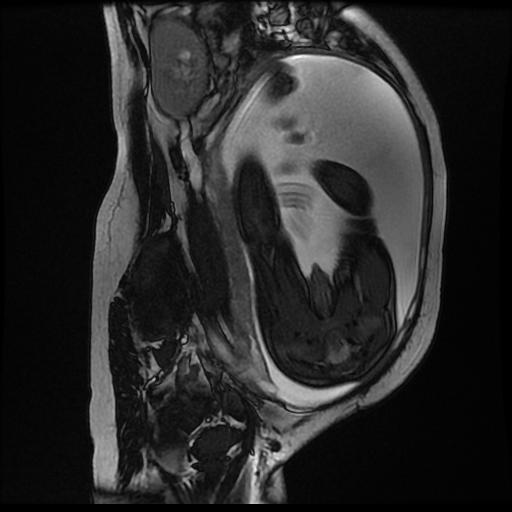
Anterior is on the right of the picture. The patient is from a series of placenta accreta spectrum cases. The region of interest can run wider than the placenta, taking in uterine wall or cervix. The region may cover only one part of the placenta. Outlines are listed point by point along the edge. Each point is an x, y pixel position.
MRI of the pelvis in pregnancy, sagittal plane, balanced turbo field echo.
Position of the placental region of interest: outline (222, 122) (214, 125) (206, 137) (203, 174) (210, 212) (226, 252) (236, 316) (234, 368) (246, 385) (263, 395) (276, 397) (278, 390) (265, 365) (249, 313) (249, 280) (217, 145).
Measurements: The region spans about 55% of the picture's height.